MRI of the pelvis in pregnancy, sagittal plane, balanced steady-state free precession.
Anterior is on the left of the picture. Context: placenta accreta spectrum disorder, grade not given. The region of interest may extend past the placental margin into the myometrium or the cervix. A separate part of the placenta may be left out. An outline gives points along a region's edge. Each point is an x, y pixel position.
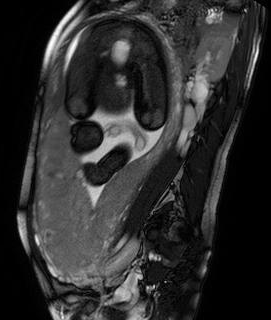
From top to bottom the region of interest for placenta accreta covers roughly 55% of the picture.
Position of the region of interest for placenta accreta: outline 60,106 76,171 94,210 100,193 121,169 151,150 156,149 159,156 114,237 99,288 56,280 49,273 33,231 38,155 44,133.